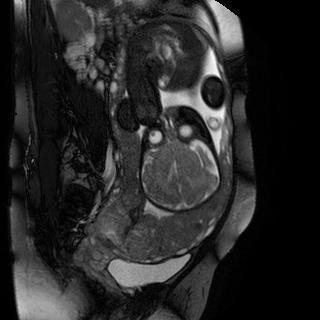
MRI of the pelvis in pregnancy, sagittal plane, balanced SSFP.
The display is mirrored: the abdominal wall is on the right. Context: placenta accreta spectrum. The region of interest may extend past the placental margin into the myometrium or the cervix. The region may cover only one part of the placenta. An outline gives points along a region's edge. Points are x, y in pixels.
Measurements: The placenta accreta region of interest fills about 8% of the picture.
Position of the placenta accreta region of interest: outline 116,128 112,188 88,224 87,234 114,254 136,262 177,256 203,241 220,222 232,192 230,155 223,150 224,179 219,193 206,204 163,221 145,218 139,215 143,203 136,181 137,140.